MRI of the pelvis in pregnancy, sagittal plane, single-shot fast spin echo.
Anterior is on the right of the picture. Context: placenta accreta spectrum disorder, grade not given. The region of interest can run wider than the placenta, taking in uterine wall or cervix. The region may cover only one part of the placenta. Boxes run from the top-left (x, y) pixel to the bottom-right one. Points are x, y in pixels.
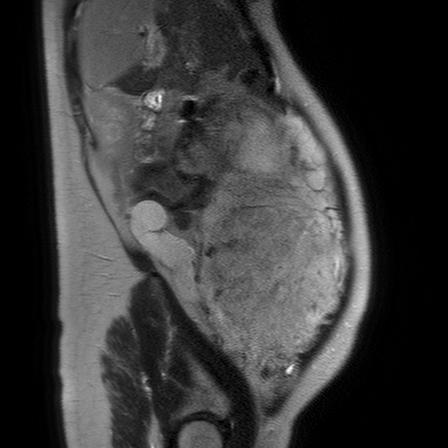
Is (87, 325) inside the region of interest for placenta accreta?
No, it lies outside the region.
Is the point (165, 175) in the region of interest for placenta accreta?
No, it lies outside the region.
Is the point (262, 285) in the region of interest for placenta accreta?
Yes, it is inside.
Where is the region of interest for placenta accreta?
Region of interest for placenta accreta: box (198, 201) to (345, 364).